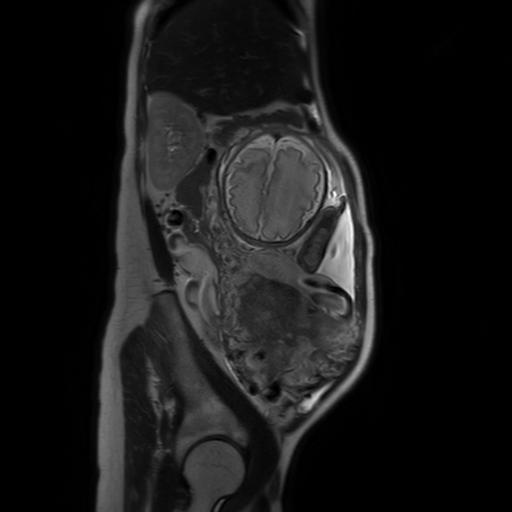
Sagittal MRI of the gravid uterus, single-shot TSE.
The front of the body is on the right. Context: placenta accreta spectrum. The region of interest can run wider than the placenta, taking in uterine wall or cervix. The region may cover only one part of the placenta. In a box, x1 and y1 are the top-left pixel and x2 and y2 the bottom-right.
The placenta accreta region of interest fills about 6% of the picture.
Position of the placenta accreta region of interest: box x1=216 y1=249 x2=359 y2=401.